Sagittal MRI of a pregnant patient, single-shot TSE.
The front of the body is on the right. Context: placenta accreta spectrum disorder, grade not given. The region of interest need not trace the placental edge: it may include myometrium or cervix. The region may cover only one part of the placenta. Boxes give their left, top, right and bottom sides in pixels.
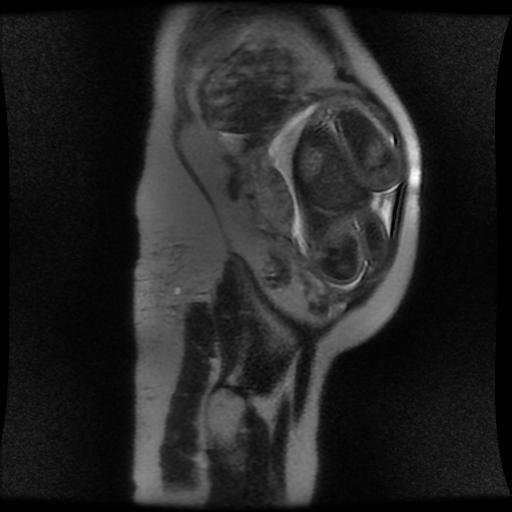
The placental region of interest fills about 1% of the picture.
{"placental region of interest": "box left=250, top=151, right=292, bottom=240"}